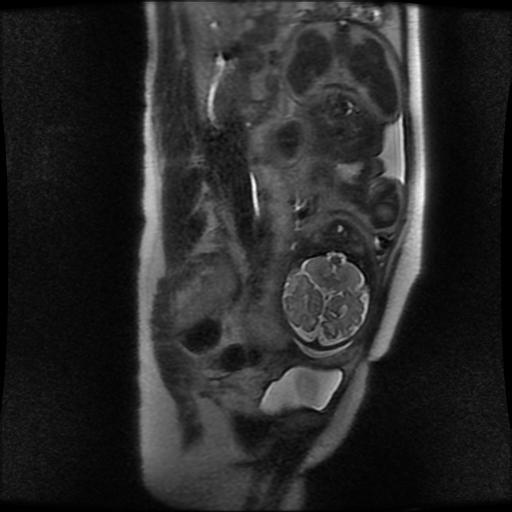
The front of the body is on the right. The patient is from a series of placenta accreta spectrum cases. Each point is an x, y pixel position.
Sagittal MRI of a pregnant patient, single-shot fast spin echo.
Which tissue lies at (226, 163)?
Iliopsoas muscle.
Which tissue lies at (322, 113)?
Fetal trunk.
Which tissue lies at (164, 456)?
Subcutaneous fat.
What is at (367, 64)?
Fetal limb.
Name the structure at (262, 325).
Placenta.